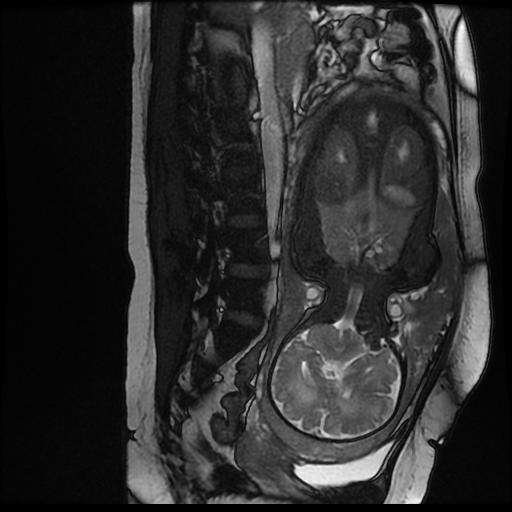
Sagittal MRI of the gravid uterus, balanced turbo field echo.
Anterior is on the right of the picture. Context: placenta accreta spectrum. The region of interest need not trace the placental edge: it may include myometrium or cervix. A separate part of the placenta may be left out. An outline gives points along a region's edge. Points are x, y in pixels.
Measurements: The placenta accreta region of interest takes up about 4% of the picture's area.
Placenta accreta region of interest: outline 442,189 436,226 442,246 440,279 415,301 409,316 408,382 394,418 370,437 348,443 327,443 299,436 292,433 273,411 267,399 264,375 251,408 245,436 252,461 294,456 310,462 348,462 380,446 404,418 458,304 461,261 453,215.